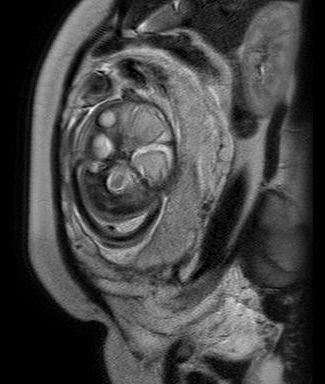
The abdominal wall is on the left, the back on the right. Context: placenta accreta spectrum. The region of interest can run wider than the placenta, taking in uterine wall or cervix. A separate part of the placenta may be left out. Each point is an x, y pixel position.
Placental MRI, sagittal.
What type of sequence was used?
Single-shot fast spin echo.
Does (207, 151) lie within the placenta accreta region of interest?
Yes, it lies within the region.
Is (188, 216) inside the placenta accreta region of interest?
Yes, it lies within the region.